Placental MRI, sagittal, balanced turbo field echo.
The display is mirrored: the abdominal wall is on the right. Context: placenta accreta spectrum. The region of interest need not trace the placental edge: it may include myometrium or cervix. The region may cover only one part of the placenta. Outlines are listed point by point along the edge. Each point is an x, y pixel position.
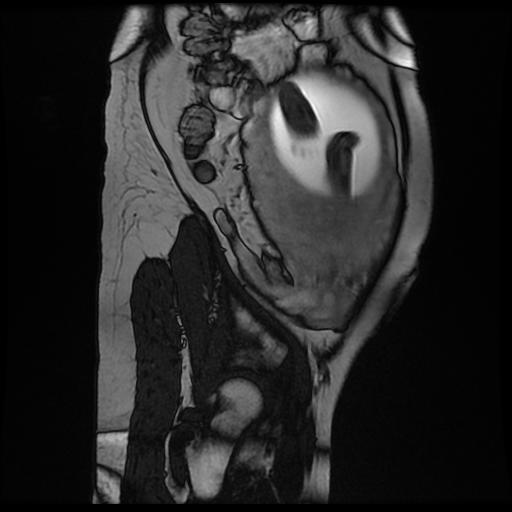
- The placental region of interest spans about 20% of the picture's height.
- It is at most about 55% as thick as it is long.
Position of the placental region of interest: outline (279, 170) (263, 212) (275, 241) (300, 266) (342, 270) (386, 241) (396, 209) (393, 174) (352, 201) (315, 193).